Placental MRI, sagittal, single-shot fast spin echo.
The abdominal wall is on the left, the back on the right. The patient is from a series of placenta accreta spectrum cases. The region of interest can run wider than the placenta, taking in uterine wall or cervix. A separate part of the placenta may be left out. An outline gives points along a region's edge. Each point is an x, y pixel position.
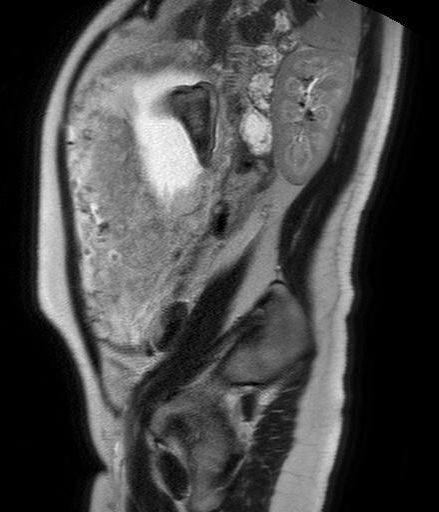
Placental region of interest: outline 107,106 119,107 134,159 161,206 212,167 222,141 229,146 229,175 202,248 168,301 158,339 134,354 101,343 88,325 64,187 62,150 70,132.
- The region spans about 50% of the picture's height.
- It fills about 10% of the picture.